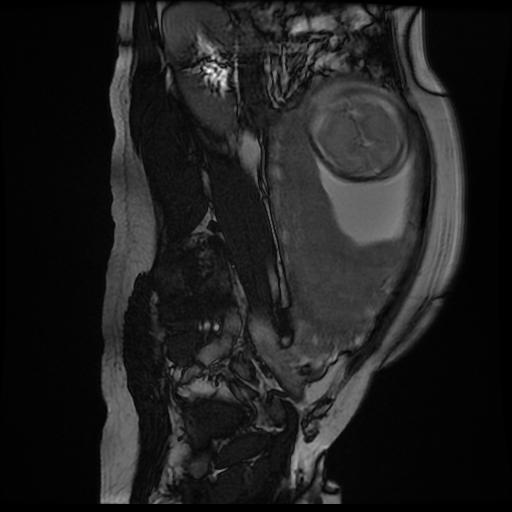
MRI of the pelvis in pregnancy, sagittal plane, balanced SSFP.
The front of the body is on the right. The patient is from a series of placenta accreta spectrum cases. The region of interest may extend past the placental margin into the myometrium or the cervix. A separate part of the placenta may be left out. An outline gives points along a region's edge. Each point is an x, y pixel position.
Placenta accreta region of interest: outline (306, 106) (283, 113) (272, 130) (265, 187) (284, 257) (293, 349) (330, 364) (363, 339) (414, 240) (404, 232) (393, 242) (355, 246) (341, 231) (317, 177).
- From top to bottom the region covers roughly 50% of the picture.